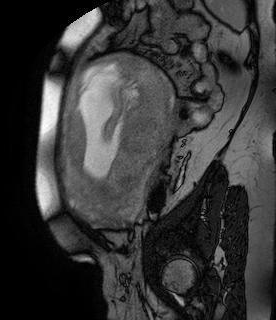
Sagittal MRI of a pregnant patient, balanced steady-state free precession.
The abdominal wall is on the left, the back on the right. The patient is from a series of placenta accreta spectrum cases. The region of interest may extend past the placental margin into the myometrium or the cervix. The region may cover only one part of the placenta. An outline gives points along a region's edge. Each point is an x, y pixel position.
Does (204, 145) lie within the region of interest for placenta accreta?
No, it lies outside the region.
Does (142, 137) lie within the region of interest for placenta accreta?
Yes, it lies within the region.
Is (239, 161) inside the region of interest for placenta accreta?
No.
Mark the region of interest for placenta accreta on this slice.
Region of interest for placenta accreta: outline (128, 53) (151, 61) (176, 92) (167, 160) (146, 191) (148, 218) (128, 227) (95, 230) (71, 212) (63, 186) (58, 146) (62, 111) (68, 97) (79, 112) (84, 130) (80, 163) (83, 174) (90, 180) (105, 179) (118, 158) (121, 126) (141, 95) (140, 87) (123, 70) (121, 56).